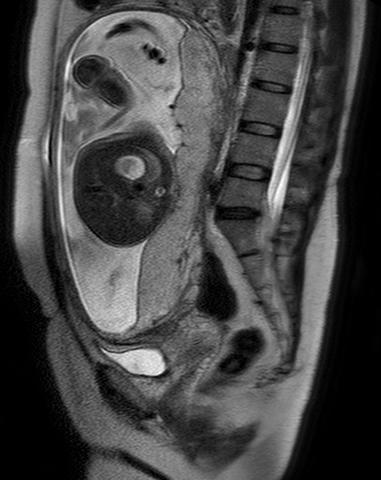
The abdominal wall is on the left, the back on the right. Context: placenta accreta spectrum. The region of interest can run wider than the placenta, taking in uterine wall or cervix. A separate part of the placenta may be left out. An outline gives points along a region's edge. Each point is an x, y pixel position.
MRI of the pelvis in pregnancy, sagittal plane, two sequences at about the same level.
Image 1, single-shot turbo spin echo (ssh-TSE): region of interest for placenta accreta, outline 190,19 213,39 222,66 225,122 205,195 194,302 195,311 212,319 219,333 212,347 191,356 124,341 139,318 142,249 180,197 174,154 185,131 175,108.
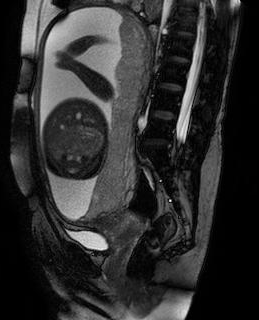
Image 2, BTFE (balanced gradient echo): region of interest, outline 127,11 141,21 150,40 153,58 143,107 137,121 135,185 127,204 132,213 143,219 144,225 139,237 126,248 97,229 75,223 86,215 98,178 110,155 114,103 121,94 118,77 123,57 120,27.